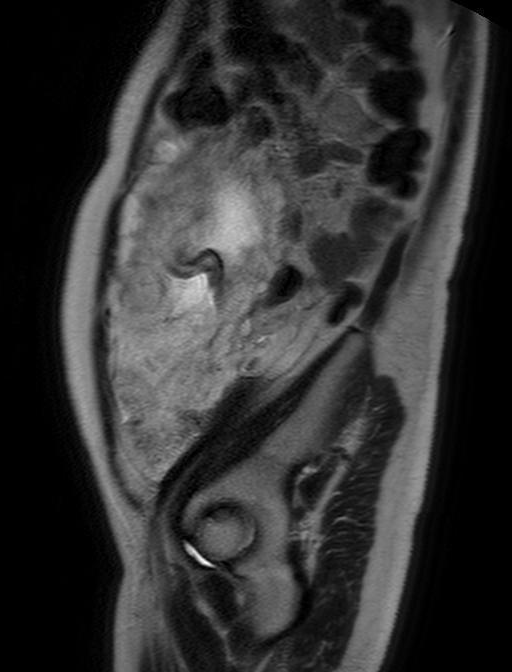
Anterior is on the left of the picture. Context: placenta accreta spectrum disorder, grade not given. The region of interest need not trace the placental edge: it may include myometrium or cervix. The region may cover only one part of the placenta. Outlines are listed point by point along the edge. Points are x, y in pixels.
Sagittal MRI of a pregnant patient, single-shot fast spin echo, slices from one side toward the other.
Image 1: placental region of interest, outline (171, 156) (209, 165) (213, 180) (210, 218) (174, 257) (163, 311) (181, 310) (252, 249) (271, 257) (238, 365) (173, 448) (141, 453) (116, 412) (107, 331) (135, 179).
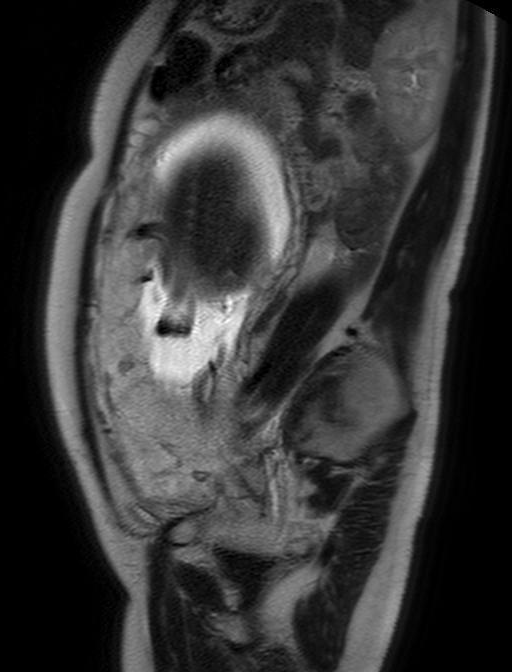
Image 2: region of interest, outline (135, 172) (141, 191) (132, 328) (141, 364) (203, 418) (232, 368) (226, 476) (217, 501) (203, 510) (169, 508) (141, 497) (123, 471) (98, 410) (92, 353) (95, 240) (110, 202).
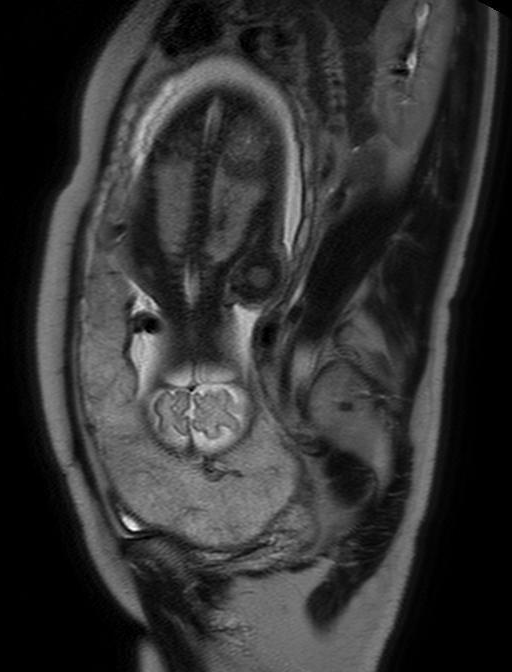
Image 3: region of interest, outline (118, 170) (111, 236) (128, 296) (124, 345) (139, 410) (157, 447) (190, 464) (226, 461) (248, 442) (261, 403) (276, 431) (306, 461) (315, 492) (313, 536) (295, 545) (192, 548) (130, 513) (108, 485) (88, 440) (77, 312) (98, 200).
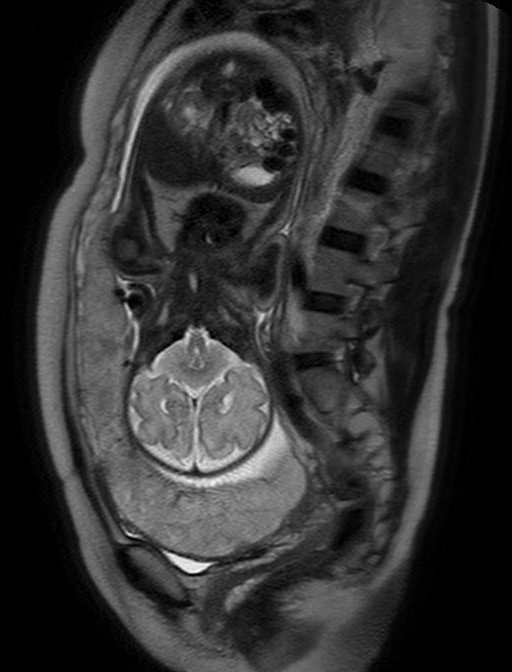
Image 4: region of interest, outline (106, 199) (107, 249) (130, 335) (123, 416) (141, 464) (165, 485) (222, 493) (268, 481) (300, 438) (328, 499) (318, 527) (248, 555) (199, 560) (144, 540) (127, 523) (89, 456) (77, 392) (75, 234) (83, 209).
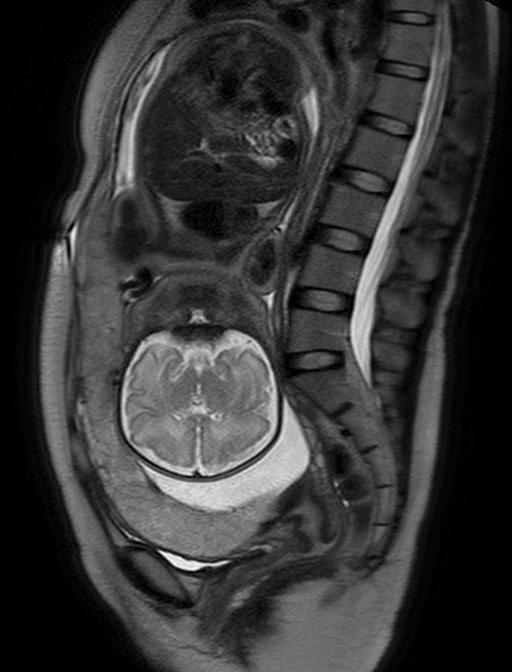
Image 5: region of interest, outline (110, 185) (105, 222) (119, 321) (113, 378) (113, 431) (119, 447) (154, 488) (208, 515) (240, 511) (279, 494) (318, 455) (335, 498) (336, 532) (326, 542) (296, 550) (291, 541) (268, 542) (219, 561) (193, 562) (136, 535) (105, 503) (82, 432) (77, 362) (81, 227) (90, 199).
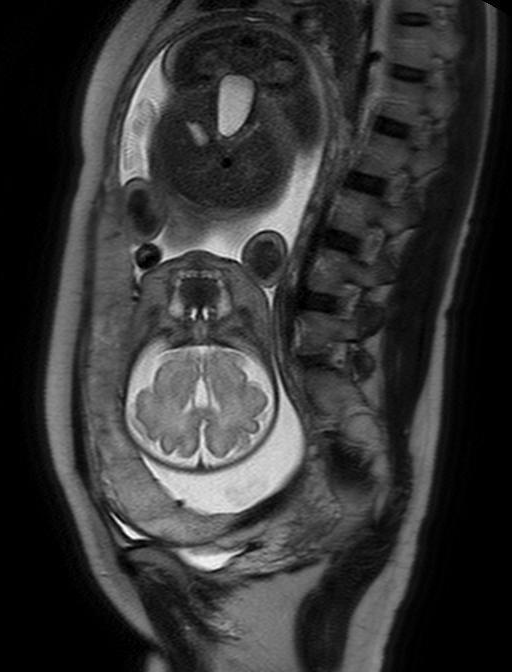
Image 6: region of interest, outline (110, 171) (130, 294) (119, 347) (119, 415) (132, 458) (175, 506) (221, 518) (266, 503) (316, 456) (334, 509) (334, 524) (319, 536) (194, 555) (129, 524) (106, 501) (85, 440) (76, 381) (93, 279) (92, 228).
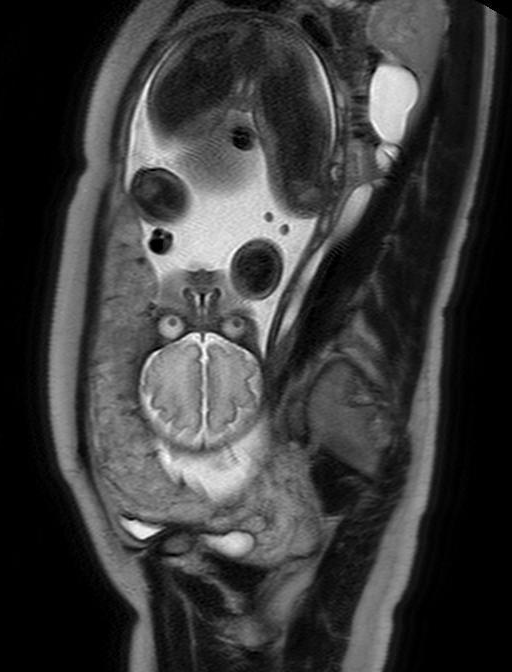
Image 7: region of interest, outline (117, 190) (151, 279) (132, 385) (144, 424) (165, 470) (193, 493) (260, 521) (251, 533) (217, 536) (137, 523) (95, 470) (89, 363) (107, 210).
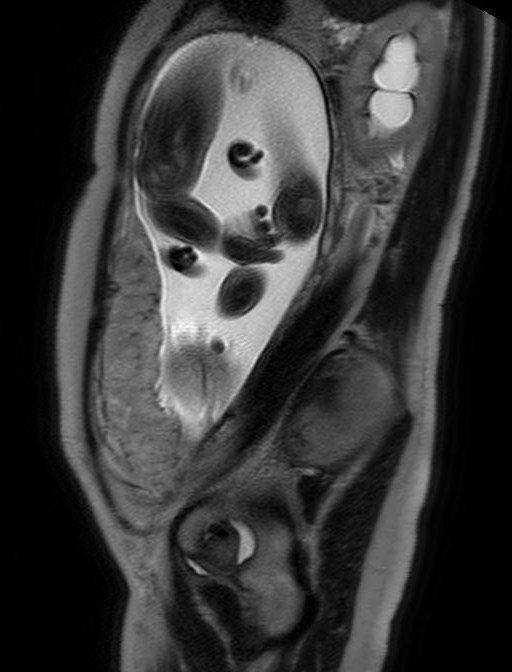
Image 8: region of interest, outline (129, 191) (157, 282) (156, 401) (195, 441) (180, 483) (145, 498) (107, 463) (93, 418) (110, 251).
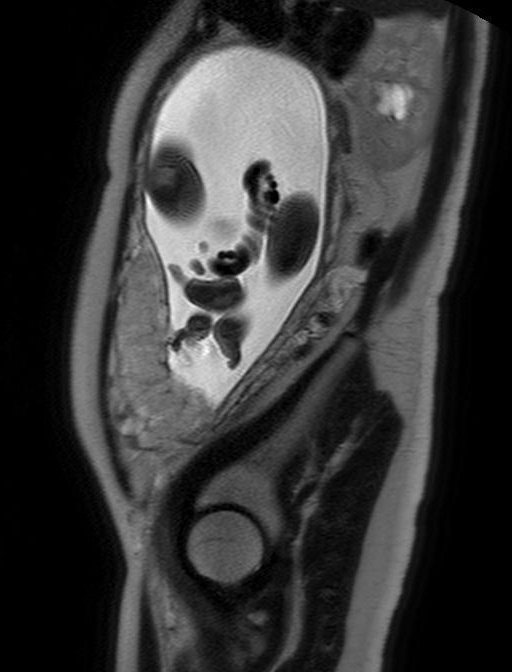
Image 9: region of interest, outline (135, 199) (163, 282) (162, 364) (217, 408) (210, 429) (190, 448) (157, 452) (130, 445) (115, 422) (106, 371).
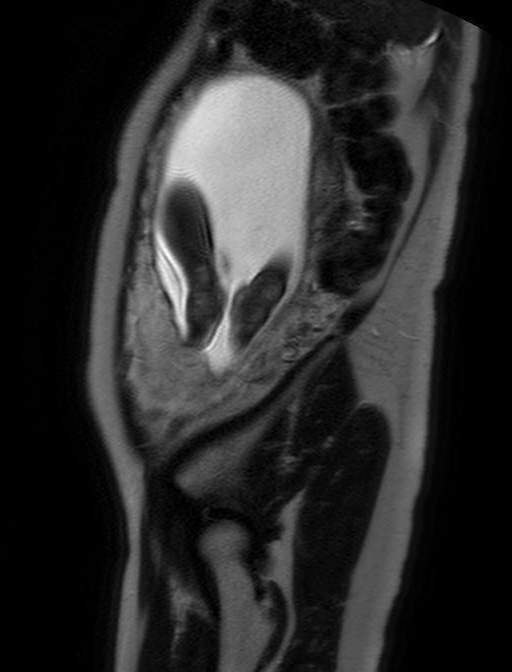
Image 10: region of interest, outline (140, 209) (148, 265) (175, 334) (203, 352) (211, 374) (238, 378) (199, 412) (166, 425) (137, 412) (127, 375) (124, 284).